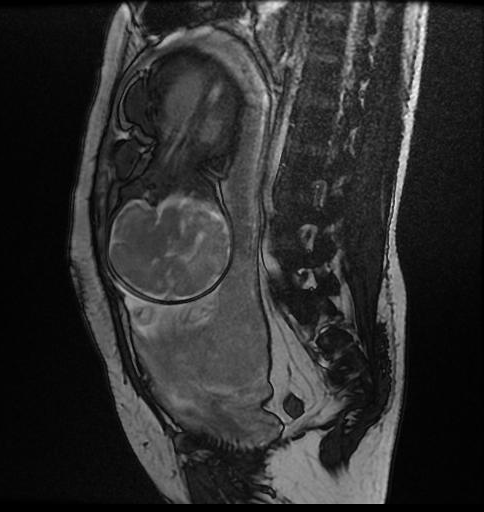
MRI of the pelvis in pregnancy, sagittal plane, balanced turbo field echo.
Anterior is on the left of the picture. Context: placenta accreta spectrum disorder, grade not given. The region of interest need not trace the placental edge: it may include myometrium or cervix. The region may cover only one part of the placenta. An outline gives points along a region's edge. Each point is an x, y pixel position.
- From top to bottom the region of interest for placenta accreta covers roughly 65% of the picture.
Region of interest for placenta accreta: outline 261,108 265,159 255,190 256,258 272,363 272,393 261,405 281,425 267,449 225,443 178,424 137,370 129,339 131,326 153,340 173,329 194,335 199,320 216,314 235,253 227,196 248,126.